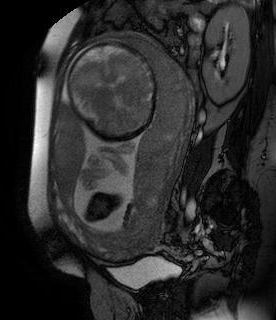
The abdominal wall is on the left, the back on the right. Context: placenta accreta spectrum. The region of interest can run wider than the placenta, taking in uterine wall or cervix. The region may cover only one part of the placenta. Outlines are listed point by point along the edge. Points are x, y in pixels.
MRI of the pelvis in pregnancy, sagittal plane, balanced SSFP.
Placental region of interest: outline 128,31 142,32 171,54 189,79 194,105 190,140 170,192 159,240 151,253 119,262 86,251 56,219 50,161 55,107 63,103 82,135 83,154 71,196 77,217 93,232 113,234 132,225 138,211 135,167 141,142 155,120 160,95 155,70 146,55 118,32.
The region fills about 14% of the picture.